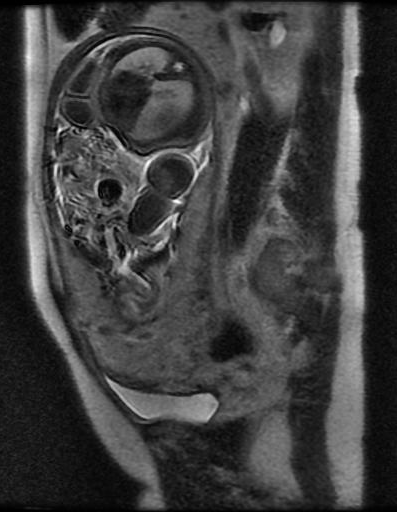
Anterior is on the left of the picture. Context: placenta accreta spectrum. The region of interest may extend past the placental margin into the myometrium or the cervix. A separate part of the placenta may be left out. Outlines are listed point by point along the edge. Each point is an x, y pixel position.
MRI of the pelvis in pregnancy, sagittal plane, single-shot fast spin echo.
{"region of interest for placenta accreta": "outline 216,161 206,300 211,357 227,367 227,383 192,395 129,385 106,373 85,344 58,259 48,193 65,241 97,273 113,311 127,321 147,321 163,309 179,218 195,179"}
The region spans about 45% of the picture's height.